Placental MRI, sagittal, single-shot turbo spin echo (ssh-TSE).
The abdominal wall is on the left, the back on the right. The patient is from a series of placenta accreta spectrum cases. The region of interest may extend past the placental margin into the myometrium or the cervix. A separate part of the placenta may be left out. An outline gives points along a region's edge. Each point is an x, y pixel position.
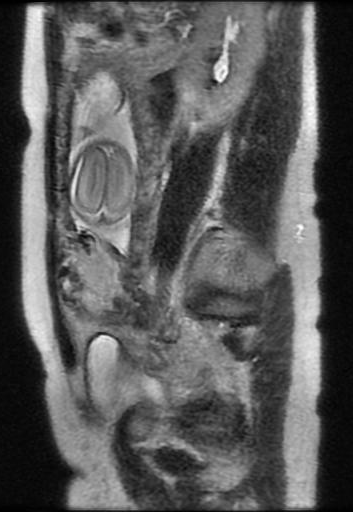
Position of the placenta accreta region of interest: outline 140,129 156,141 151,243 155,288 172,304 166,341 91,321 59,291 61,223 77,236 89,233 122,259 133,244.
At its thickest the region measures about 30% of its long extent. From top to bottom the region covers roughly 40% of the picture.